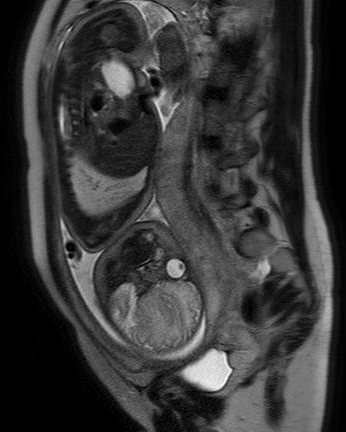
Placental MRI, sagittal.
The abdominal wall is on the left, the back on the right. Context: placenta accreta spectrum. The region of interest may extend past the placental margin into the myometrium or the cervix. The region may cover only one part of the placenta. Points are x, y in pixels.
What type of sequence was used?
Single-shot fast spin echo.
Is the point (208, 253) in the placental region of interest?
Yes, it lies within the region.
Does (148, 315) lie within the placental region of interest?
No, it lies outside the region.
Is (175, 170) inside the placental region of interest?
Yes, it lies within the region.